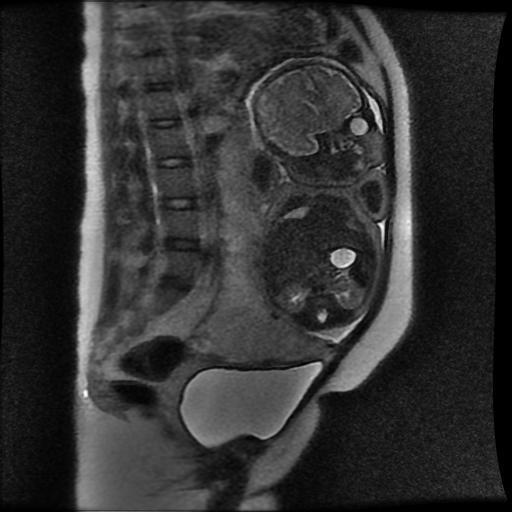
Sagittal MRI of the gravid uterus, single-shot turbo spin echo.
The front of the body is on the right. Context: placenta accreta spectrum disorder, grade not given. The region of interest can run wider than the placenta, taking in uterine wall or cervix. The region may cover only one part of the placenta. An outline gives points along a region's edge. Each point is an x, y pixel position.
Placenta accreta region of interest: outline 240,101 224,120 217,148 219,286 190,344 199,356 219,363 283,369 324,357 333,347 278,321 258,293 255,275 260,215 245,175 248,133.
The region fills about 5% of the picture.